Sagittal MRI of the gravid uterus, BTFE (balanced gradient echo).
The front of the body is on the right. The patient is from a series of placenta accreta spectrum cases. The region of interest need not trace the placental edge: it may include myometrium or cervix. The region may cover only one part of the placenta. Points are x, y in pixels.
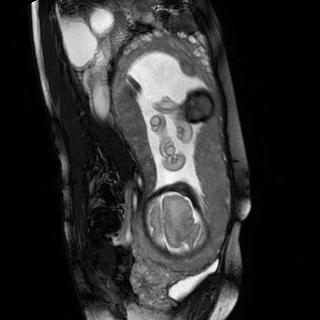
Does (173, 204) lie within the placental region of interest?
No.
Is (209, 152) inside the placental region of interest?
Yes.
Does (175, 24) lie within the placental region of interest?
No.